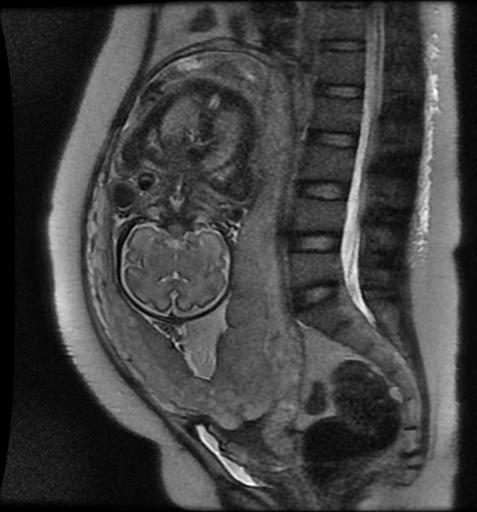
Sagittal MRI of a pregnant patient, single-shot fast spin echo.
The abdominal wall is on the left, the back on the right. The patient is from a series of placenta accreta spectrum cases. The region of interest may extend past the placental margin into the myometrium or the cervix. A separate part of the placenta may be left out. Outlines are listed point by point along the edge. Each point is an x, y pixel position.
Placental region of interest: outline (274, 71) (286, 71) (294, 90) (292, 166) (279, 208) (280, 265) (302, 384) (291, 459) (251, 466) (220, 448) (203, 413) (150, 389) (119, 355) (94, 314) (86, 245) (99, 182) (121, 296) (195, 375) (212, 376) (235, 288) (234, 262) (260, 182).
From top to bottom the region covers roughly 75% of the picture. It takes up about 12% of the picture's area.